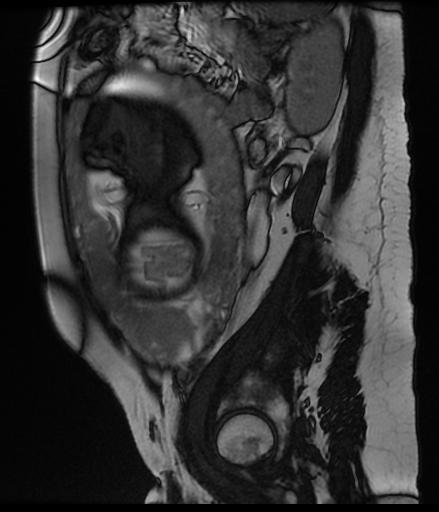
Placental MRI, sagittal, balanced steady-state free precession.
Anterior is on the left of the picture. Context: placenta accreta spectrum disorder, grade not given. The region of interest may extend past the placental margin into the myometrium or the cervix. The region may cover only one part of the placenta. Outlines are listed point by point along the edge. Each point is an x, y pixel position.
The placental region of interest fills about 7% of the picture. From top to bottom the region covers roughly 55% of the picture.
Position of the placental region of interest: outline (176, 76) (202, 86) (232, 127) (241, 158) (244, 249) (240, 280) (218, 338) (205, 355) (171, 369) (149, 365) (131, 350) (91, 285) (81, 242) (90, 206) (87, 201) (103, 217) (119, 287) (140, 303) (186, 314) (194, 321) (199, 316) (211, 268) (210, 206) (202, 136) (169, 89).